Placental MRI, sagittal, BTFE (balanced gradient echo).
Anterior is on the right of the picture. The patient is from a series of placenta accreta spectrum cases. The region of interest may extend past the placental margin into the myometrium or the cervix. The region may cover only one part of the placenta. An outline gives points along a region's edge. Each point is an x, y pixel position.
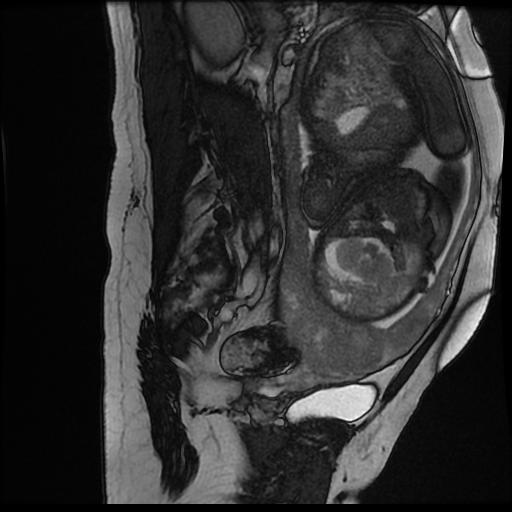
The placenta accreta region of interest fills about 5% of the picture.
Placenta accreta region of interest: outline 288,106 283,165 286,240 279,306 296,358 289,374 257,383 266,395 323,383 346,384 401,355 435,317 478,198 475,159 464,216 454,240 431,287 398,320 383,329 339,318 314,288 308,232 292,172 294,130.